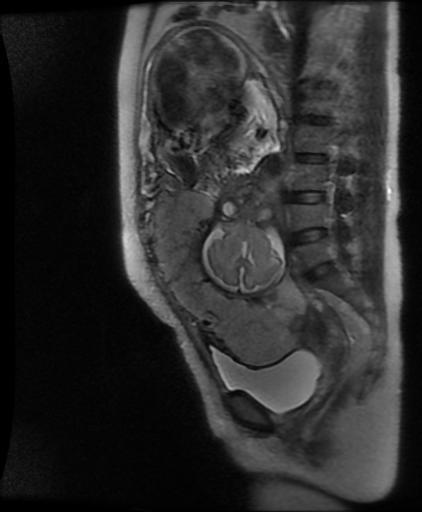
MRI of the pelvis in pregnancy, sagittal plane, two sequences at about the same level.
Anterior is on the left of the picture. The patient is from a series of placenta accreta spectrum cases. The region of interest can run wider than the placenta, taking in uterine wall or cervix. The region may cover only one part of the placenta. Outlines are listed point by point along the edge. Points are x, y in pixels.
Image 1, single-shot fast spin echo: placental region of interest, outline 145,156 195,191 207,192 213,202 209,224 197,246 197,269 209,287 235,302 263,302 281,286 290,269 328,302 345,346 323,366 311,352 300,348 274,364 255,369 215,348 177,304 148,247 142,200.
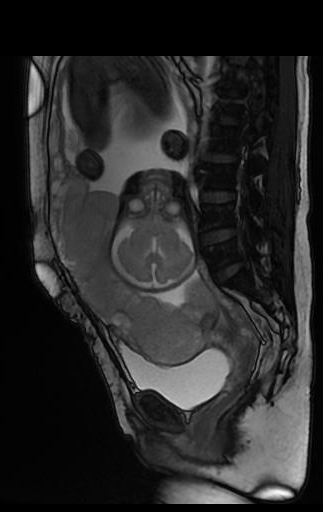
Image 2, balanced SSFP: region of interest, outline 57,157 86,191 116,199 106,260 129,292 180,307 190,283 205,271 249,311 261,340 246,373 234,377 217,346 161,368 132,350 80,297 51,229 49,163.